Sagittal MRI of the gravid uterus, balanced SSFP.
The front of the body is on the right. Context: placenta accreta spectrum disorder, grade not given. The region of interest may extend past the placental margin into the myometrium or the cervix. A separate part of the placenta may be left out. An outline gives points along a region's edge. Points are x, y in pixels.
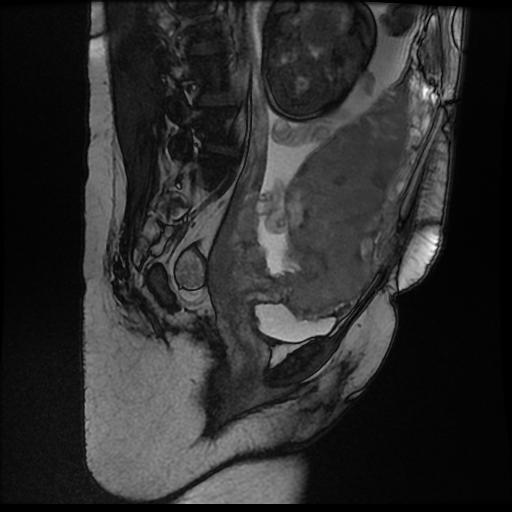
The placental region of interest takes up about 11% of the picture's area. It spans about 50% of the picture's height.
Placental region of interest: outline (407, 73) (297, 168) (287, 191) (287, 241) (298, 268) (274, 275) (256, 234) (265, 152) (253, 102) (248, 154) (209, 252) (207, 282) (216, 314) (238, 316) (251, 305) (279, 302) (298, 321) (339, 321) (356, 305) (393, 248) (398, 214) (425, 143).